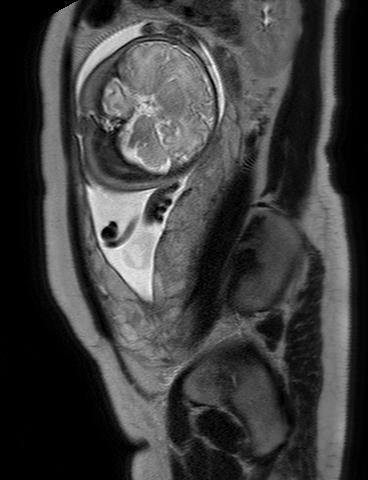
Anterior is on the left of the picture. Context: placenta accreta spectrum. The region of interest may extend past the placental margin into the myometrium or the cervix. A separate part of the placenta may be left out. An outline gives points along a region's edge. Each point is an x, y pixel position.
MRI of the pelvis in pregnancy, sagittal plane, single-shot turbo spin echo (ssh-TSE).
The placental region of interest fills about 8% of the picture. From top to bottom the region covers roughly 55% of the picture.
{"placental region of interest": "outline 232,102 240,123 240,149 218,193 196,256 188,306 187,359 167,365 143,365 120,346 98,295 84,247 76,137 85,201 99,251 148,306 153,298 158,248 171,213 217,137"}